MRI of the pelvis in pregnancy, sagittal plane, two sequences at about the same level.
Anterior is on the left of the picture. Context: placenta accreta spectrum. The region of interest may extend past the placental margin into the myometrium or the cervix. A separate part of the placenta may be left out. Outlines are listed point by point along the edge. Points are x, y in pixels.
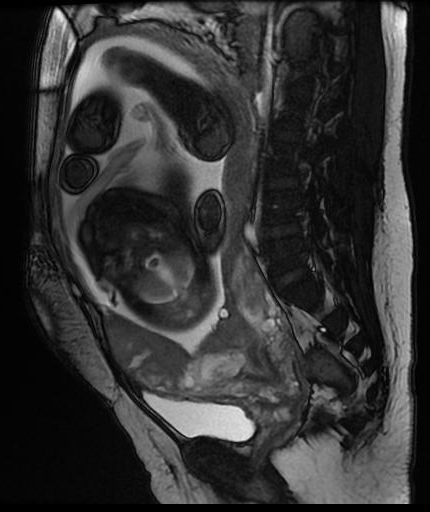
Image 1, balanced turbo field echo: region of interest for placenta accreta, outline (221, 73) (244, 91) (254, 114) (256, 162) (243, 224) (244, 241) (286, 318) (306, 372) (300, 407) (280, 419) (219, 401) (168, 398) (137, 382) (114, 351) (101, 319) (111, 310) (185, 352) (202, 343) (216, 321) (225, 301) (224, 168) (234, 132) (218, 82).
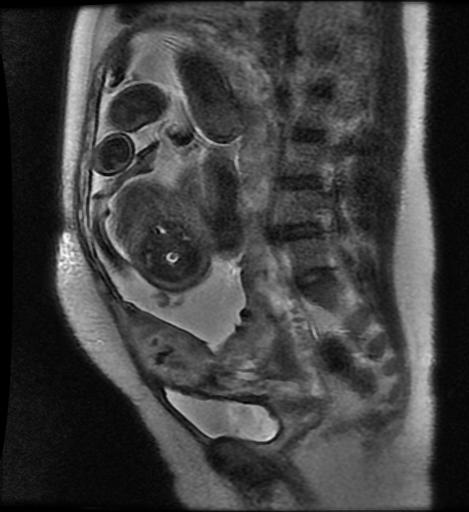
Image 2, single-shot TSE: region of interest, outline (226, 48) (249, 53) (279, 99) (271, 238) (284, 285) (316, 355) (316, 394) (206, 395) (165, 384) (141, 361) (123, 305) (178, 328) (214, 354) (243, 318) (249, 297) (240, 125) (230, 72) (219, 50).